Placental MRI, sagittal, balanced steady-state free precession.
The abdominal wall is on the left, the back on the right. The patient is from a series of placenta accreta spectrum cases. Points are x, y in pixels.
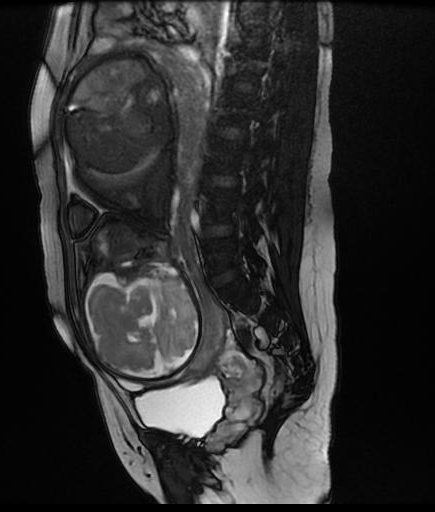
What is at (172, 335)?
Fetal brain.
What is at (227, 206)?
Maternal vertebral body.
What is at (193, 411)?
Maternal bladder.
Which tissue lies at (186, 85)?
Placenta.